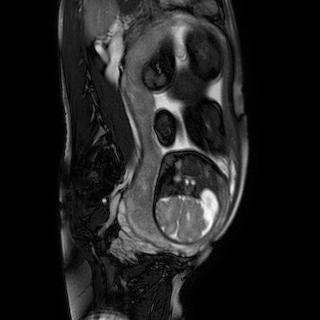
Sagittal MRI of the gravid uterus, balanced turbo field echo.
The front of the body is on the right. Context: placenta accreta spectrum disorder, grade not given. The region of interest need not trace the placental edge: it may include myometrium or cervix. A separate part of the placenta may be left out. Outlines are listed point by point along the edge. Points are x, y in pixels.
Placental region of interest: outline (167, 18) (137, 38) (124, 60) (124, 87) (142, 143) (131, 183) (119, 201) (118, 222) (128, 236) (175, 252) (150, 217) (151, 193) (161, 156) (151, 137) (153, 99) (140, 79) (141, 64) (164, 35).
Measurements: At its thickest the region measures about 15% of its long extent.